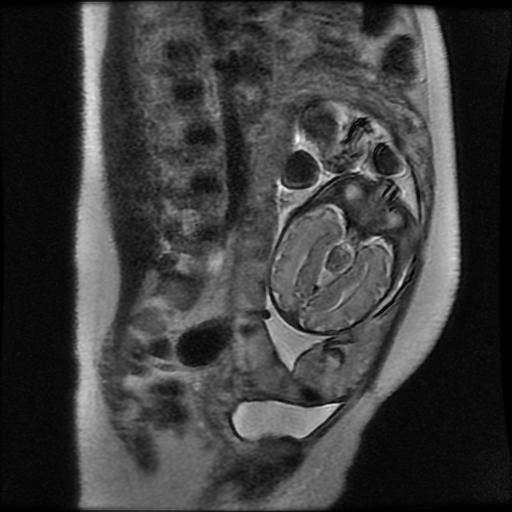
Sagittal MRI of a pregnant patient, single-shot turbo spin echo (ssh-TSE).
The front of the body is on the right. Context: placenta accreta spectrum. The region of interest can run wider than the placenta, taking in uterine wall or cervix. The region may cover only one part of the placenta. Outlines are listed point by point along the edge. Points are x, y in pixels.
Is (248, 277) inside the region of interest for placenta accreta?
Yes, it is inside.
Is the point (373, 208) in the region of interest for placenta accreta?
No, it is outside.
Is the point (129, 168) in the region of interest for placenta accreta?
No, it is outside.
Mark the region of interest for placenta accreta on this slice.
Region of interest for placenta accreta: outline (294, 116) (264, 119) (256, 133) (228, 286) (235, 358) (231, 388) (242, 399) (278, 399) (300, 405) (341, 400) (349, 394) (371, 368) (400, 303) (393, 302) (377, 316) (305, 351) (292, 368) (286, 370) (272, 350) (265, 325) (274, 218) (272, 183).